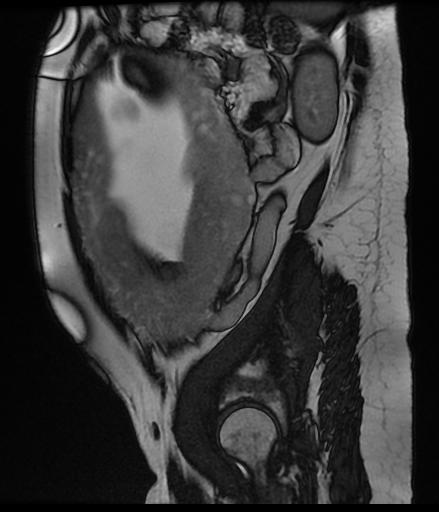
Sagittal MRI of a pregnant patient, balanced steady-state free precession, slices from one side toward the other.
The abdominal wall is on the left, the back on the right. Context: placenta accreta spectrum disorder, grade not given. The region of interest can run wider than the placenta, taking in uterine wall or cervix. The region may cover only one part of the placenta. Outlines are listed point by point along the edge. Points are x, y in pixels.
Image 1: region of interest for placenta accreta, outline (184, 58) (220, 98) (256, 193) (208, 324) (193, 340) (162, 350) (143, 346) (100, 290) (78, 227) (93, 204) (112, 204) (144, 271) (163, 284) (182, 274) (195, 186) (183, 163) (189, 122) (177, 69).
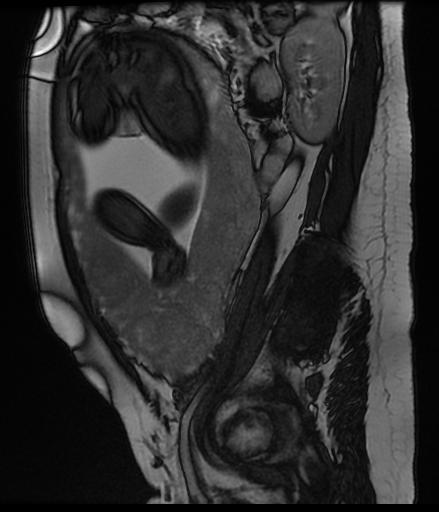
Image 2: region of interest, outline (190, 41) (225, 84) (249, 150) (259, 216) (212, 351) (192, 374) (171, 382) (128, 355) (81, 278) (69, 238) (64, 178) (71, 149) (82, 208) (103, 236) (147, 284) (163, 291) (179, 285) (208, 175) (209, 112) (188, 58).
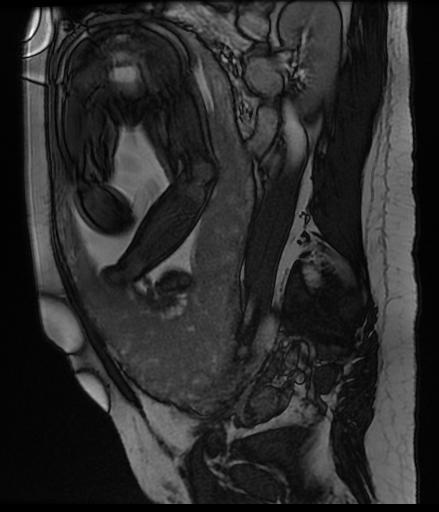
Image 3: region of interest, outline (220, 110) (242, 143) (256, 193) (236, 283) (235, 342) (243, 375) (227, 407) (198, 413) (162, 403) (111, 353) (73, 277) (58, 205) (65, 203) (70, 237) (108, 291) (126, 294) (159, 319) (185, 316) (194, 298) (190, 255) (223, 176) (215, 135).
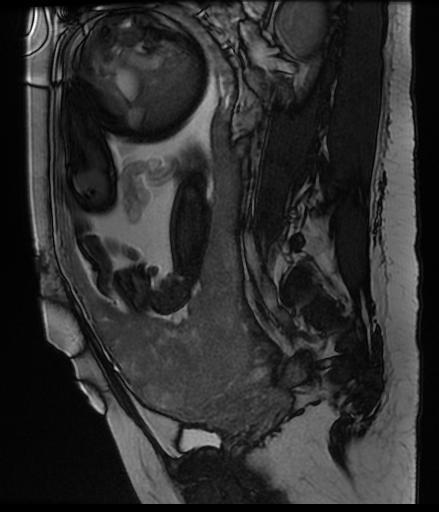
Image 4: region of interest, outline (219, 105) (230, 115) (241, 183) (238, 246) (245, 300) (279, 352) (271, 381) (290, 395) (286, 416) (263, 440) (239, 442) (142, 402) (97, 340) (54, 244) (56, 202) (78, 261) (106, 304) (183, 323) (202, 286) (208, 254) (215, 172) (210, 125).
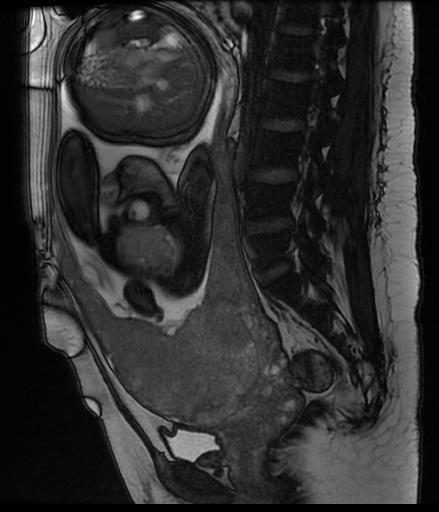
Image 5: region of interest, outline (220, 139) (235, 144) (232, 175) (244, 267) (301, 397) (294, 419) (262, 444) (230, 440) (140, 405) (111, 369) (61, 267) (66, 248) (81, 279) (114, 317) (173, 336) (207, 300) (219, 186) (213, 161).
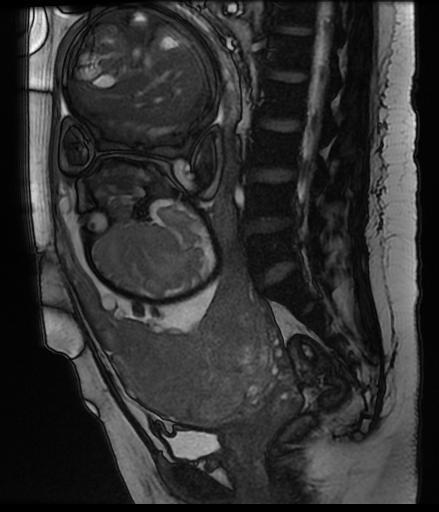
Image 6: region of interest, outline (227, 129) (240, 144) (233, 201) (242, 254) (281, 332) (301, 395) (299, 409) (281, 429) (253, 437) (166, 419) (134, 400) (73, 292) (53, 229) (58, 214) (71, 253) (107, 314) (153, 334) (188, 337) (219, 289) (215, 224).
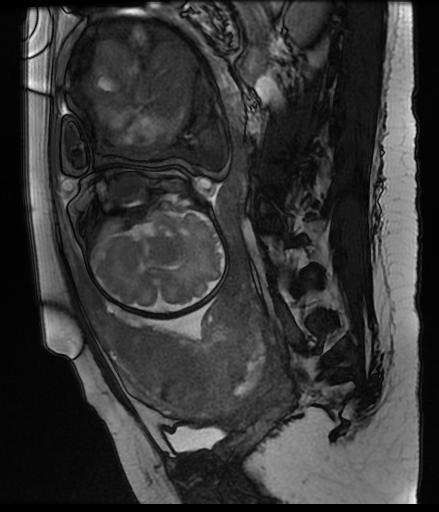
Image 7: region of interest, outline (238, 141) (248, 196) (243, 239) (291, 377) (285, 414) (262, 429) (246, 432) (220, 422) (169, 417) (128, 391) (84, 313) (61, 240) (61, 211) (66, 234) (95, 294) (118, 324) (177, 340) (202, 339) (203, 321) (234, 270) (231, 244) (216, 203).
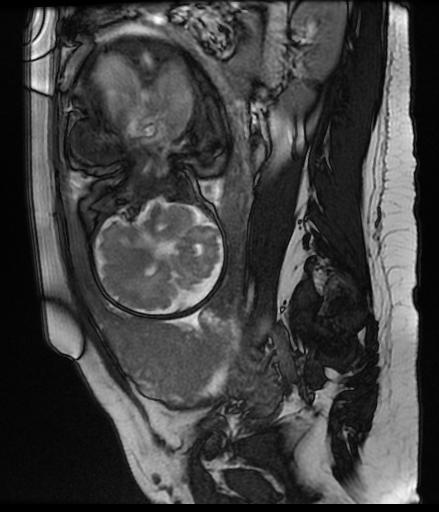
Image 8: region of interest, outline (244, 130) (252, 184) (234, 368) (216, 403) (171, 409) (140, 390) (108, 348) (87, 310) (72, 271) (65, 196) (97, 294) (114, 316) (130, 323) (135, 319) (175, 325) (203, 337) (201, 313) (219, 299) (230, 280) (233, 240) (223, 218) (223, 191) (238, 135).
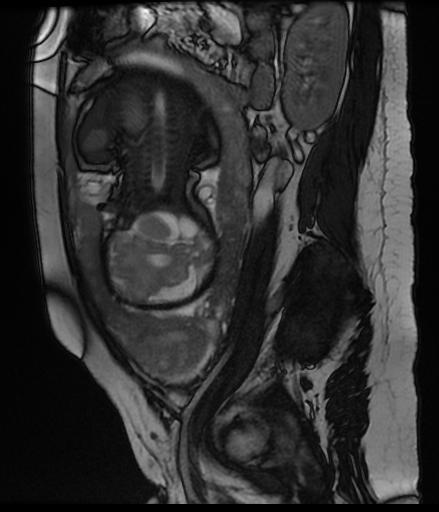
Image 9: region of interest, outline (187, 63) (215, 78) (239, 109) (249, 142) (253, 224) (222, 347) (192, 384) (172, 387) (162, 386) (145, 373) (115, 336) (76, 263) (70, 226) (75, 201) (92, 207) (98, 215) (100, 270) (106, 290) (124, 313) (196, 320) (220, 255) (218, 196) (225, 148) (220, 119) (186, 74).
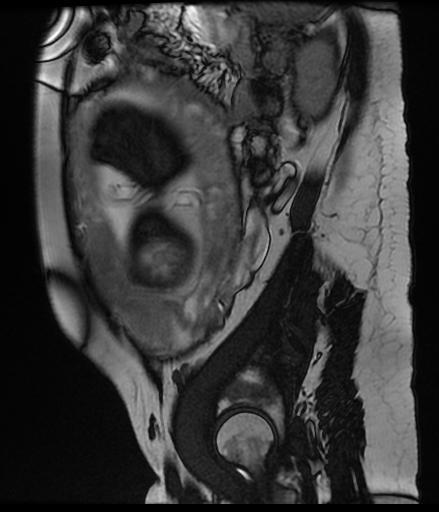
Image 10: region of interest, outline (167, 82) (196, 86) (225, 111) (228, 154) (238, 192) (238, 238) (221, 327) (211, 329) (175, 355) (158, 357) (128, 334) (102, 295) (83, 247) (83, 231) (87, 219) (108, 221) (113, 231) (114, 269) (137, 299) (179, 300) (195, 290) (203, 269) (205, 239) (201, 168) (186, 134) (168, 111) (164, 100).